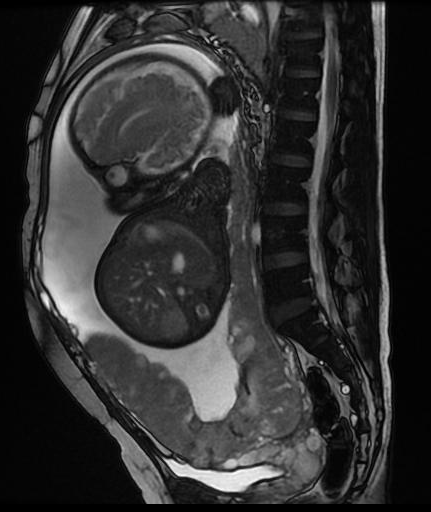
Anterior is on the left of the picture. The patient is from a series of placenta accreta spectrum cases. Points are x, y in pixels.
MRI of the pelvis in pregnancy, sagittal plane, balanced turbo field echo.
Maternal vertebral body: (298, 94).
Fetal brain: (165, 124) and (109, 142).
Amniotic fluid: (82, 226).
Fetal trunk: (209, 262).
Placenta: (244, 263).